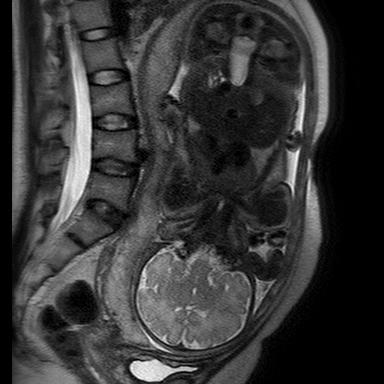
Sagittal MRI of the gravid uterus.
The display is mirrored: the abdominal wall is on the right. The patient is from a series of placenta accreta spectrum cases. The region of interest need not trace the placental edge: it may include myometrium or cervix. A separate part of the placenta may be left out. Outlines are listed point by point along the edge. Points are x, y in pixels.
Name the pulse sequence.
Single-shot fast spin echo.
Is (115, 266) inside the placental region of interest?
Yes, it lies within the region.
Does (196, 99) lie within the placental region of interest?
No, it is outside.
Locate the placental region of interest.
Placental region of interest: outline 185,9 166,22 150,43 138,82 151,154 136,201 98,260 99,318 85,327 81,341 89,362 98,368 155,353 132,316 128,288 132,268 153,227 157,185 170,160 171,142 162,129 159,108 177,61 188,18.